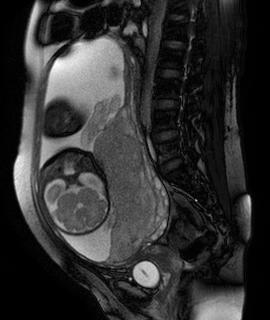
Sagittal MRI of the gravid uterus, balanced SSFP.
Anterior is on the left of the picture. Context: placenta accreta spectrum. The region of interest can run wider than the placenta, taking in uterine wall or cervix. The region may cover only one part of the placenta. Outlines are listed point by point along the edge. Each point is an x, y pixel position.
Placenta accreta region of interest: outline 134,102 148,156 170,201 167,221 155,242 172,248 182,258 180,271 167,270 153,260 140,260 127,267 103,266 98,261 109,257 117,206 112,185 93,150 100,132 123,107.
Measurements: The region is at most about 30% as thick as it is long. From top to bottom the region covers roughly 55% of the picture.